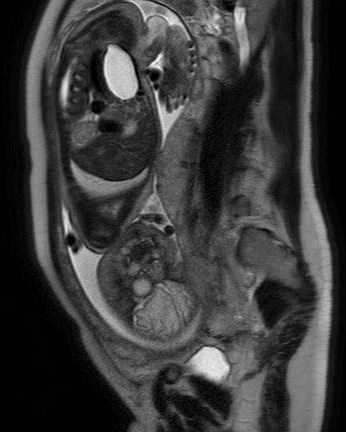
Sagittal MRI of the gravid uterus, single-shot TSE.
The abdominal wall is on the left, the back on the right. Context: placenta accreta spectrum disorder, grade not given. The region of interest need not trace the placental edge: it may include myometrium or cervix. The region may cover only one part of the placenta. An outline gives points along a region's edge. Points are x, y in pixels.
The placenta accreta region of interest takes up about 3% of the picture's area.
{"placenta accreta region of interest": "outline (195, 106) (203, 110) (192, 165) (195, 236) (206, 271) (203, 299) (190, 277) (179, 228) (167, 209) (159, 183) (160, 158) (167, 138) (187, 109)"}